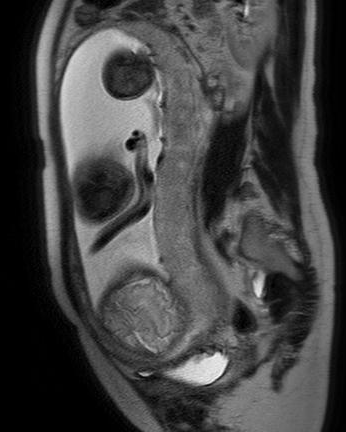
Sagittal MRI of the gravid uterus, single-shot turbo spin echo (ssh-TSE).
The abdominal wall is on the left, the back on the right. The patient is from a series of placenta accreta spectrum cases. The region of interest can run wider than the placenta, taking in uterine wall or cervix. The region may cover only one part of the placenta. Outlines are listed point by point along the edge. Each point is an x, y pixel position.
- From top to bottom the region of interest for placenta accreta covers roughly 75% of the picture.
- It fills about 8% of the picture.
Position of the region of interest for placenta accreta: outline 120,20 167,27 179,36 201,72 213,111 194,207 205,260 223,298 217,326 207,340 196,343 207,327 205,318 170,277 156,229 157,180 167,145 167,78 150,48 122,30.